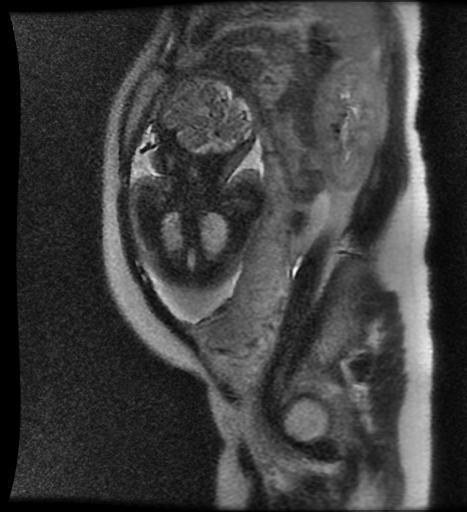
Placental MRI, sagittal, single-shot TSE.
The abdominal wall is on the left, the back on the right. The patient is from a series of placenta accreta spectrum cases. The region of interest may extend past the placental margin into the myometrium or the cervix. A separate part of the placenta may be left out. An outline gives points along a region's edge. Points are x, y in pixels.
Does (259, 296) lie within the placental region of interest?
Yes, it lies within the region.
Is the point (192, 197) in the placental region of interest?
No, it lies outside the region.
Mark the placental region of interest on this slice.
Placental region of interest: outline (266, 126) (290, 181) (293, 231) (288, 292) (262, 363) (232, 364) (201, 348) (188, 329) (219, 310) (269, 221).